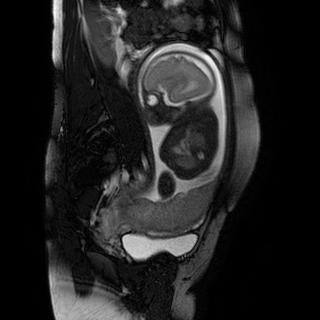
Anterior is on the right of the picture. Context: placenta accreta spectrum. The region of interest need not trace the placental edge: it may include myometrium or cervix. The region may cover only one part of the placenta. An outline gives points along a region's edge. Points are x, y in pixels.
Sagittal MRI of the gravid uterus, BTFE (balanced gradient echo).
- The placental region of interest is at most about 30% as thick as it is long.
- It fills about 4% of the picture.
Placental region of interest: outline (216, 180) (164, 203) (137, 200) (132, 205) (123, 200) (105, 212) (104, 225) (110, 235) (138, 230) (151, 236) (191, 231) (200, 226) (208, 212).